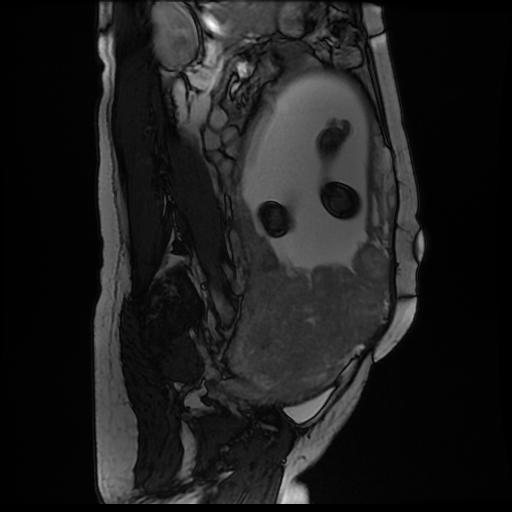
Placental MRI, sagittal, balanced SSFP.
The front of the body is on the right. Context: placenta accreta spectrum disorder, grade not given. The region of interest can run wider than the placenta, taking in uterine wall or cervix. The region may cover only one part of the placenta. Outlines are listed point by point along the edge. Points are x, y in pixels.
- The region of interest for placenta accreta is at most about 50% as thick as it is long.
- It spans about 40% of the picture's height.
Region of interest for placenta accreta: outline 235,191 247,293 228,342 231,374 273,393 300,392 368,331 380,305 383,256 366,245 360,270 308,268 289,277.